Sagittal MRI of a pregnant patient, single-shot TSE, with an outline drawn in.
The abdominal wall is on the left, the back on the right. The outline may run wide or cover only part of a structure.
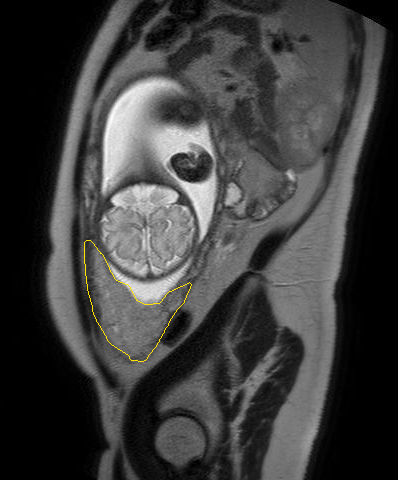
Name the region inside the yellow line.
The placenta accreta region of interest. It takes up about 3% of the picture's area.